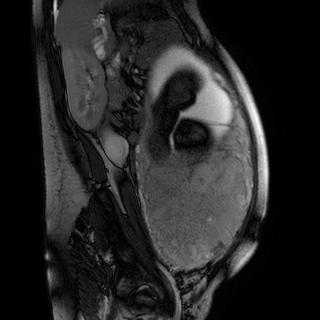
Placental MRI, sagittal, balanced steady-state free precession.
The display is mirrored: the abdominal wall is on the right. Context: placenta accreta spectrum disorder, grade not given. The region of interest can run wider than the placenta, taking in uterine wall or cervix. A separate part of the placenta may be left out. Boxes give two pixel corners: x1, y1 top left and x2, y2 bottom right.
Placenta accreta region of interest: box x1=138 y1=141 x2=250 y2=270.
- At its thickest the region measures about 65% of its long extent.
- It takes up about 10% of the picture's area.